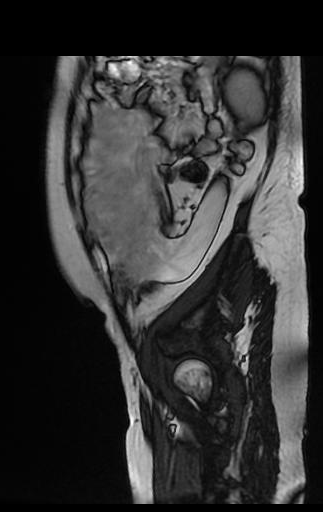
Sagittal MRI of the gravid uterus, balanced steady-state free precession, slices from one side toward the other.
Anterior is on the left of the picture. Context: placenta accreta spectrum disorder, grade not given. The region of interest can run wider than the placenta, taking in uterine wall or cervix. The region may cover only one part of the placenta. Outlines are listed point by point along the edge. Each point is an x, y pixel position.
Image 1: placental region of interest, outline (102, 109) (147, 117) (148, 138) (157, 149) (147, 177) (160, 248) (153, 275) (144, 279) (114, 266) (88, 222) (85, 158).
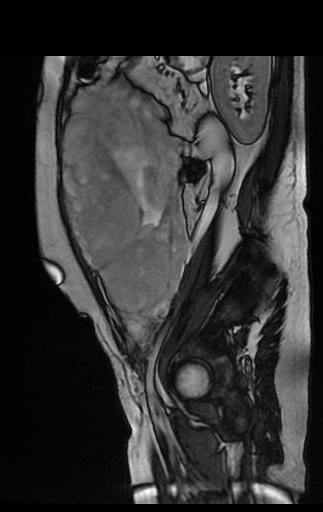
Image 2: region of interest, outline (91, 87) (154, 106) (178, 141) (185, 255) (161, 318) (128, 314) (109, 300) (76, 234) (63, 168) (64, 133) (73, 115) (90, 122) (115, 159) (141, 220) (155, 224) (164, 210) (149, 201) (147, 147) (114, 139) (77, 103) (82, 89).
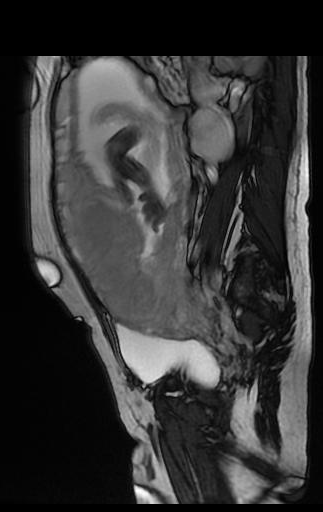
Image 3: region of interest, outline (178, 121) (190, 160) (194, 196) (188, 266) (191, 277) (202, 284) (221, 314) (226, 331) (223, 346) (214, 354) (194, 337) (148, 337) (115, 321) (69, 251) (60, 218) (59, 190) (92, 190) (114, 200) (141, 233) (137, 261) (153, 275) (161, 262) (165, 226) (175, 198) (170, 145).
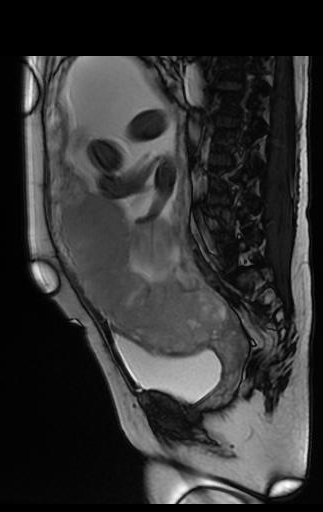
Image 4: region of interest, outline (185, 158) (190, 182) (186, 231) (193, 259) (203, 279) (238, 314) (250, 342) (236, 366) (223, 364) (211, 349) (187, 357) (155, 356) (115, 332) (85, 293) (50, 234) (49, 214) (62, 200) (88, 193) (104, 196) (125, 214) (127, 262) (136, 276) (155, 286) (171, 275) (178, 261) (172, 210).
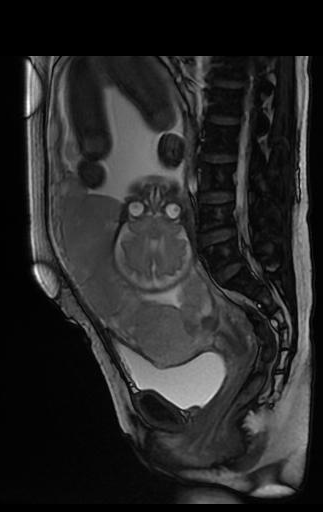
Image 5: region of interest, outline (60, 174) (76, 178) (86, 194) (116, 199) (117, 225) (110, 256) (116, 272) (138, 296) (180, 309) (182, 287) (194, 274) (200, 256) (210, 277) (247, 316) (255, 341) (246, 358) (231, 361) (218, 350) (207, 350) (183, 365) (158, 369) (109, 331) (89, 307) (56, 242) (51, 179).
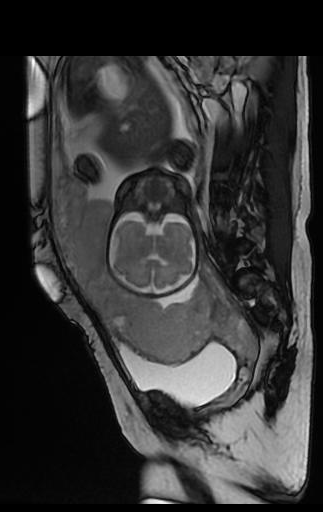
Image 6: region of interest, outline (57, 140) (66, 172) (83, 189) (86, 202) (110, 205) (105, 261) (113, 286) (166, 310) (191, 298) (207, 266) (249, 326) (256, 347) (250, 359) (214, 338) (185, 363) (171, 366) (148, 361) (107, 325) (76, 283) (58, 243) (51, 208).
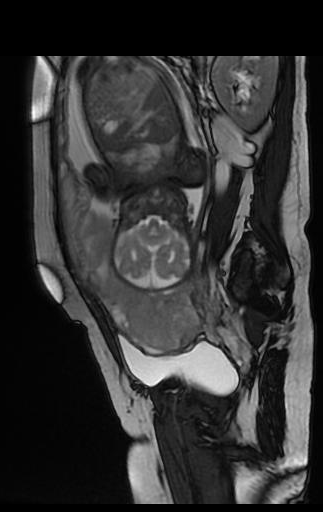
Image 7: region of interest, outline (67, 164) (82, 181) (92, 206) (111, 221) (108, 257) (114, 273) (143, 293) (168, 294) (184, 288) (197, 269) (232, 312) (250, 352) (248, 362) (230, 357) (209, 340) (191, 351) (165, 356) (145, 355) (126, 340) (111, 313) (88, 288) (70, 250) (56, 192) (56, 182).
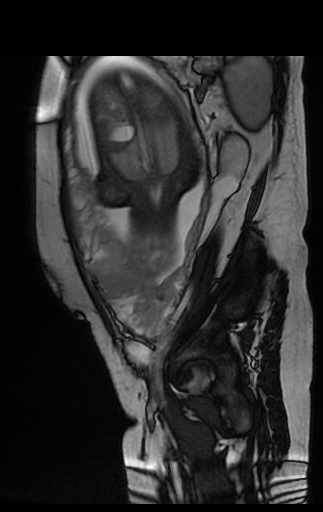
Image 8: region of interest, outline (70, 152) (80, 165) (118, 248) (132, 269) (151, 284) (168, 282) (178, 271) (186, 257) (186, 236) (204, 212) (186, 283) (178, 296) (169, 322) (169, 335) (163, 346) (139, 339) (126, 329) (86, 265) (68, 202) (67, 161).
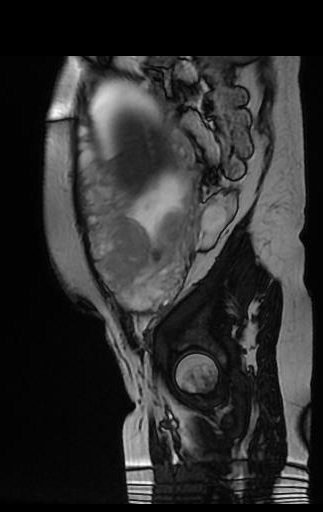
Image 9: region of interest, outline (89, 136) (112, 172) (120, 214) (144, 230) (152, 250) (165, 212) (179, 204) (197, 173) (190, 265) (165, 309) (126, 311) (105, 287) (92, 255) (80, 181) (81, 140).